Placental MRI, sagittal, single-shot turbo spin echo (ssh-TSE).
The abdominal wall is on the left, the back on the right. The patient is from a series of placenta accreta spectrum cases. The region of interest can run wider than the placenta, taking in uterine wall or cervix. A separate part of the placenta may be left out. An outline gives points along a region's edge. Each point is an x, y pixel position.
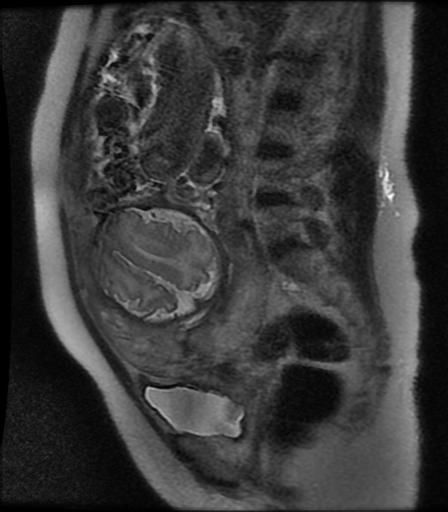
The placental region of interest spans about 45% of the picture's height. It takes up about 7% of the picture's area.
Placental region of interest: outline 238,172 268,266 265,303 245,361 280,361 269,392 247,407 132,364 107,337 83,291 69,210 76,195 88,208 86,255 105,297 147,328 182,332 228,294 233,273 217,216.